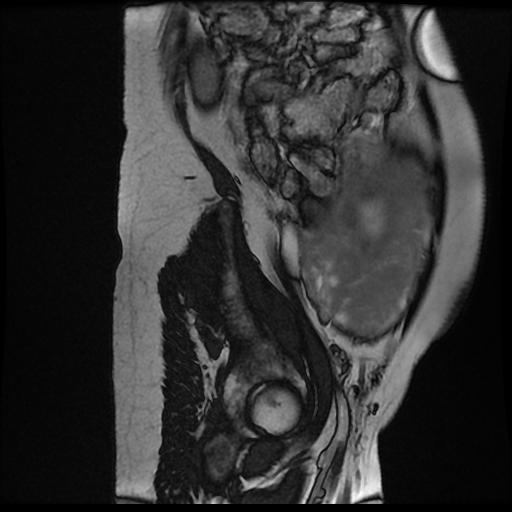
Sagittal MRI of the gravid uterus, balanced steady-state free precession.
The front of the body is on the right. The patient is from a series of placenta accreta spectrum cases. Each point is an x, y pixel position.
Position of the placenta: (397, 178).
Position of the subcutaneous fat: (190, 192).
Position of the gluteal muscle: (198, 275) and (183, 390).
Position of the iliopsoas muscle: (279, 318).
Position of the hip bone: (253, 372).
Position of the hip or thigh muscle: (264, 450).